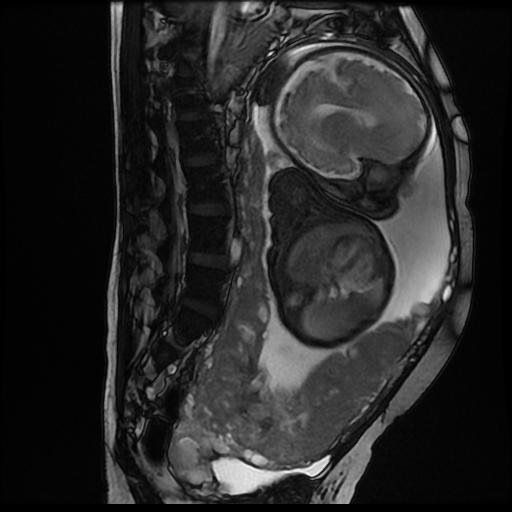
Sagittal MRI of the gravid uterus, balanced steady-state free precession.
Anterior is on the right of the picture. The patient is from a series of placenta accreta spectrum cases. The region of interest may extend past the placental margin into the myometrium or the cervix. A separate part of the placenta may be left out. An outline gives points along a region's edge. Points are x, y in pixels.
The placenta accreta region of interest fills about 10% of the picture. From top to bottom the region covers roughly 70% of the picture.
Placenta accreta region of interest: outline (248, 126) (235, 168) (238, 265) (176, 436) (175, 460) (184, 478) (206, 484) (212, 464) (223, 456) (291, 470) (322, 458) (401, 370) (431, 305) (379, 327) (345, 358) (327, 360) (290, 396) (275, 396) (258, 373) (269, 316) (259, 208) (262, 157) (259, 136).